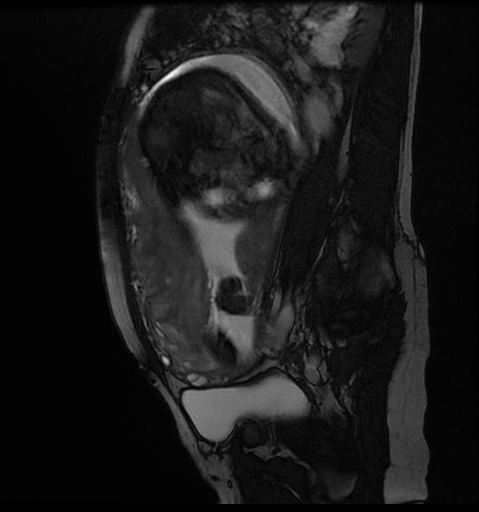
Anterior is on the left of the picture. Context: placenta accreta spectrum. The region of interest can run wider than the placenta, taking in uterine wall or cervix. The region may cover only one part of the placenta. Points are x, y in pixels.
Sagittal MRI of the gravid uterus, balanced turbo field echo.
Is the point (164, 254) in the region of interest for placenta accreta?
Yes.
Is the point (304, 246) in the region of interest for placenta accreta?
No.